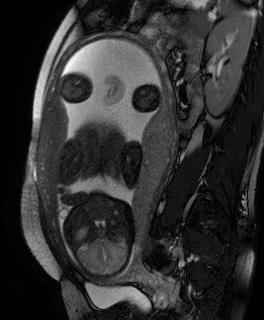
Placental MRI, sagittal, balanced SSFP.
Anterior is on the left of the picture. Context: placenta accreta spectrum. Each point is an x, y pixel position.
{"maternal kidney": "(237, 21)", "amniotic fluid": "(126, 62) and (107, 114)", "placenta": "(159, 156)", "rectum or sigmoid colon": "(158, 257)", "fetal brain": "(99, 258)"}